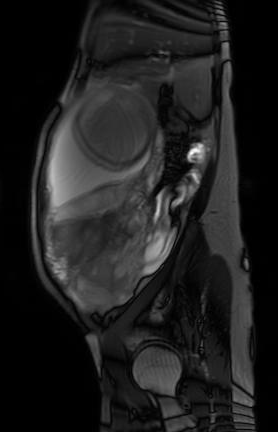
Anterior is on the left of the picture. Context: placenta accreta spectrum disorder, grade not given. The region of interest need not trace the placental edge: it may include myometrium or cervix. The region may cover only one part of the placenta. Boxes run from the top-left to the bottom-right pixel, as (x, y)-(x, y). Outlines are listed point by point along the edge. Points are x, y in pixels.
MRI of the pelvis in pregnancy, sagittal plane, two sequences at about the same level.
Image 1, balanced turbo field echo: placenta accreta region of interest, box (44, 183)-(149, 314).
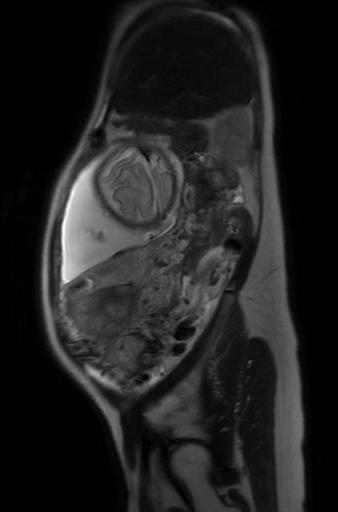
Image 2, single-shot turbo spin echo: region of interest, outline (188, 217) (196, 239) (156, 368) (146, 380) (124, 384) (86, 366) (61, 324) (60, 292) (96, 264).